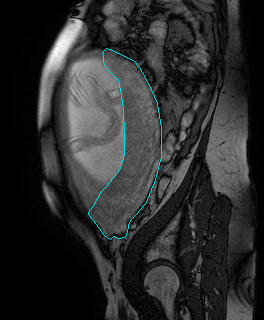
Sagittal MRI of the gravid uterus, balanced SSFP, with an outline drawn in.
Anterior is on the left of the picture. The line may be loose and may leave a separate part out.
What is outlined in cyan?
The region of interest for placenta accreta. From top to bottom the region covers roughly 60% of the picture. It takes up about 7% of the picture's area.